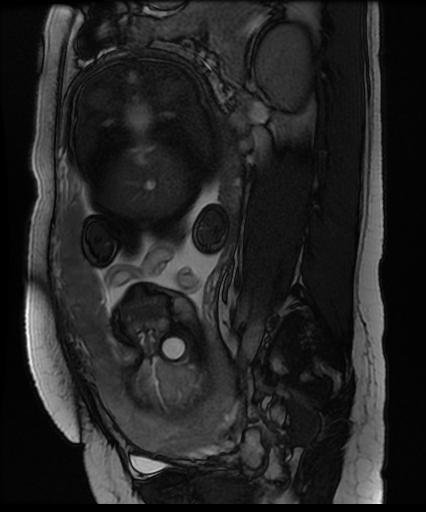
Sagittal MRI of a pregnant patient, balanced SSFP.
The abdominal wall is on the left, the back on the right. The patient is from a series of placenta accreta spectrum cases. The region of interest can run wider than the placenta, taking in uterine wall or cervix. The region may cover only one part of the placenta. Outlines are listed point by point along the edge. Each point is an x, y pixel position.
Region of interest for placenta accreta: outline (67, 167) (78, 185) (77, 245) (102, 306) (107, 346) (125, 396) (142, 414) (187, 416) (208, 403) (213, 392) (212, 311) (235, 365) (235, 396) (217, 439) (190, 455) (168, 458) (132, 447) (83, 367) (62, 313) (50, 263) (55, 211).
From top to bottom the region covers roughly 55% of the picture.